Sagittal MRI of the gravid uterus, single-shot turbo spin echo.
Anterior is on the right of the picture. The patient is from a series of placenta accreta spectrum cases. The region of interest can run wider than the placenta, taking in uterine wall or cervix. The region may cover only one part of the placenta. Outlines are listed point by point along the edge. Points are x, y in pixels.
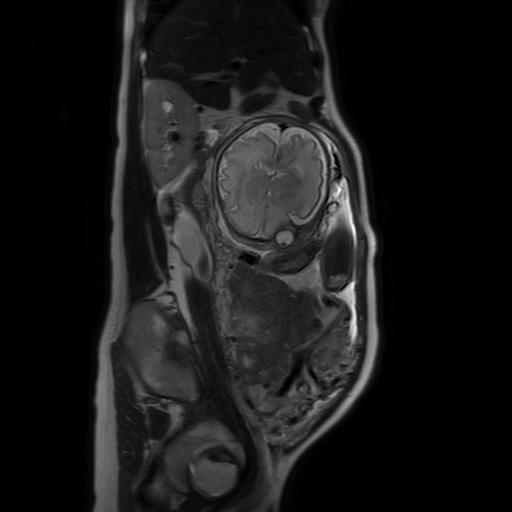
Placenta accreta region of interest: outline 209,226 231,385 249,417 276,442 292,442 336,400 358,361 348,308 319,289 291,291 254,269.
Measurements: From top to bottom the region covers roughly 40% of the picture.